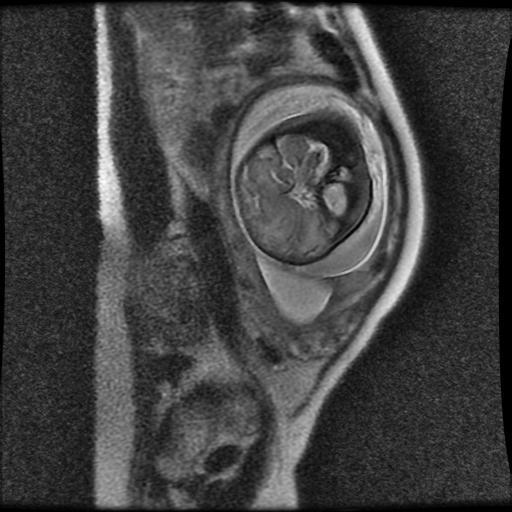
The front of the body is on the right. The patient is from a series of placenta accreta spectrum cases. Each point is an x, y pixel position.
MRI of the pelvis in pregnancy, sagittal plane, single-shot turbo spin echo.
Position of the maternal bowel: (213, 54).
Position of the paraspinal muscle: (145, 173).
Position of the fetal brain: (272, 204).
Position of the placenta: (356, 282).
Position of the myometrium: (246, 284).